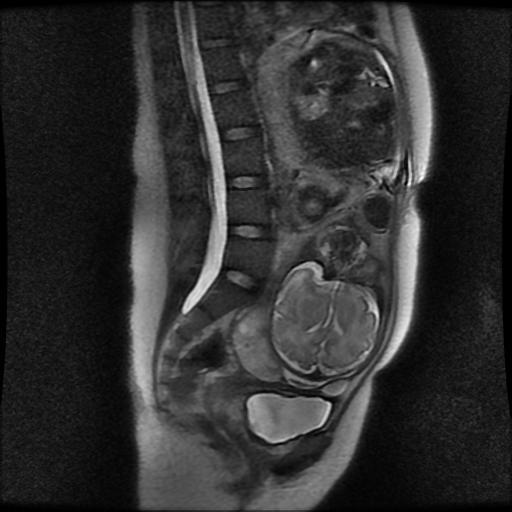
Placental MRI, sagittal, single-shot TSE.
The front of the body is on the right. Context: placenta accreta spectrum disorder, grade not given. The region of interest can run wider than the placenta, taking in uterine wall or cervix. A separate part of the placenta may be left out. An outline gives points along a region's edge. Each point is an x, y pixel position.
- The placenta accreta region of interest takes up about 3% of the picture's area.
- At its thickest the region measures about 10% of its long extent.
Position of the placenta accreta region of interest: outline (304, 31) (282, 41) (262, 62) (258, 90) (275, 173) (275, 274) (257, 301) (237, 313) (232, 327) (236, 356) (246, 378) (265, 387) (279, 389) (285, 389) (285, 386) (267, 338) (267, 311) (277, 281) (306, 239) (299, 232) (282, 224) (277, 206) (277, 175) (294, 160) (282, 74).